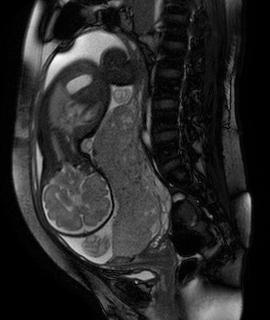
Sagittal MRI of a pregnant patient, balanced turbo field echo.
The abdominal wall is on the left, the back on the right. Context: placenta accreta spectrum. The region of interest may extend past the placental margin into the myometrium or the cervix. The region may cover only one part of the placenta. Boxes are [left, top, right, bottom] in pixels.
Position of the region of interest for placenta accreta: box [93, 103, 174, 271].
The region takes up about 10% of the picture's area. It spans about 50% of the picture's height.